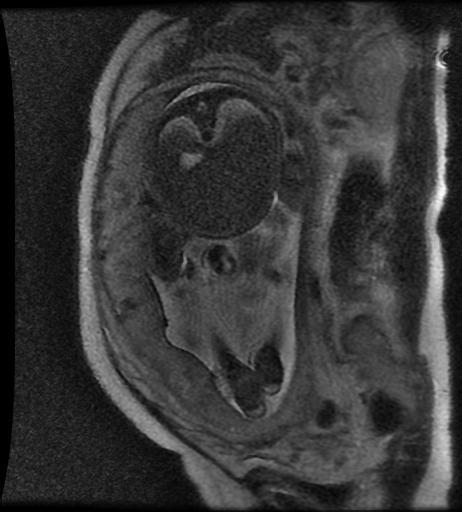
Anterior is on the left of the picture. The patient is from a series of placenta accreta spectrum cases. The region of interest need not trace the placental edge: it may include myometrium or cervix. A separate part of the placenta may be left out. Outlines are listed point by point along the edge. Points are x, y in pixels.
MRI of the pelvis in pregnancy, sagittal plane, single-shot turbo spin echo (ssh-TSE).
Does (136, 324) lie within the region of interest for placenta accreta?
Yes, it is inside.
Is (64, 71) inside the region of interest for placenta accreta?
No, it is outside.
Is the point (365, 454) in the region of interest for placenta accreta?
No, it is outside.
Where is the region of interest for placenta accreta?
Region of interest for placenta accreta: outline 124,163 138,207 142,263 162,305 169,341 201,361 250,419 282,432 278,438 233,447 192,423 153,388 118,339 100,303 98,240 103,207.